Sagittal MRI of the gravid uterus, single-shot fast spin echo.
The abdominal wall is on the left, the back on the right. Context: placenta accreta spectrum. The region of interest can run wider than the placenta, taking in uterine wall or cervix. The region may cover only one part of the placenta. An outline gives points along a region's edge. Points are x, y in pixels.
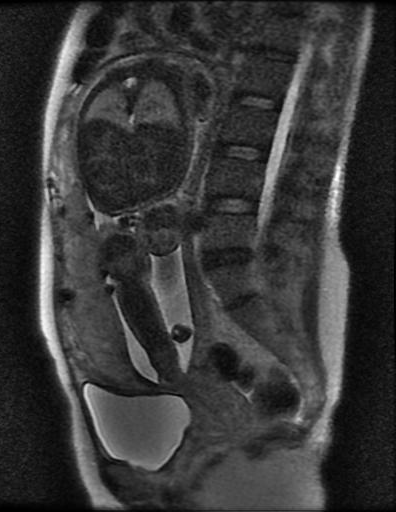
The region of interest for placenta accreta takes up about 6% of the picture's area. At its thickest the region measures about 20% of its long extent.
{"region of interest for placenta accreta": "outline 72,94 71,145 77,174 103,283 121,325 127,354 138,374 180,389 179,394 139,392 92,378 70,354 55,297 59,260 49,195 49,157 64,97"}